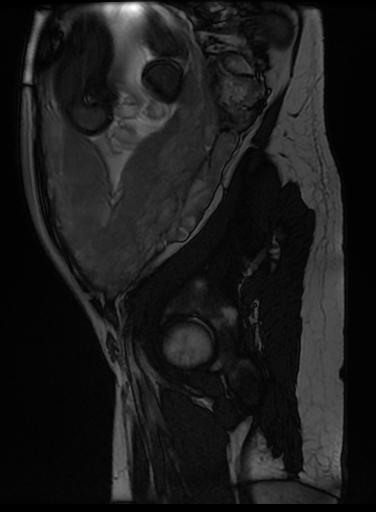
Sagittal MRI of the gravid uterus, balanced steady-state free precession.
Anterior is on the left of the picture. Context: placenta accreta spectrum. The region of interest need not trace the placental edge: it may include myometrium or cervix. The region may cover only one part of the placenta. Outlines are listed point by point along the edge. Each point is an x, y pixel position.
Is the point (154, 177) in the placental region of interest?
Yes, it lies within the region.
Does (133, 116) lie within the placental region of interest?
No, it lies outside the region.
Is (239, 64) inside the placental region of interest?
No, it is outside.
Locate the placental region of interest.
Placental region of interest: outline 194,65 218,115 217,139 170,231 113,297 79,269 53,221 43,197 41,132 66,128 94,147 111,209 125,193 129,159 141,140 167,126.